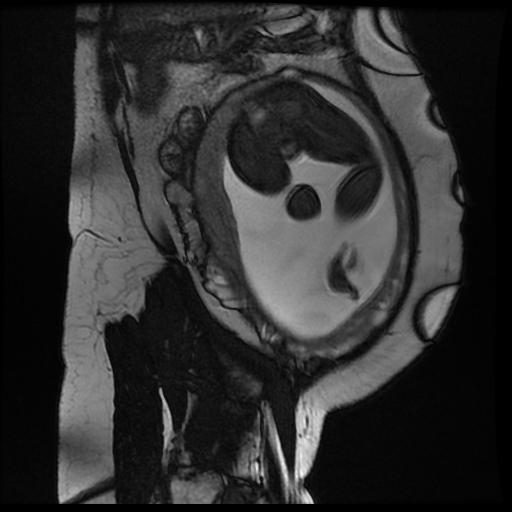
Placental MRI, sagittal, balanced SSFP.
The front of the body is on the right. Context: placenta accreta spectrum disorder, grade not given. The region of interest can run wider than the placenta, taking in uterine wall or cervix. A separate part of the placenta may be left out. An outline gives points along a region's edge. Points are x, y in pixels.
From top to bottom the placental region of interest covers roughly 55% of the picture.
{"placental region of interest": "outline (252, 82) (225, 94) (202, 139) (193, 184) (201, 224) (239, 299) (261, 331) (303, 357) (339, 354) (358, 344) (377, 326) (398, 292) (407, 266) (408, 188) (391, 143) (371, 106) (347, 90) (369, 119) (391, 167) (397, 220) (391, 263) (369, 299) (347, 320) (320, 336) (300, 336) (268, 319) (255, 301) (241, 269) (223, 176) (232, 119) (240, 103) (258, 88)"}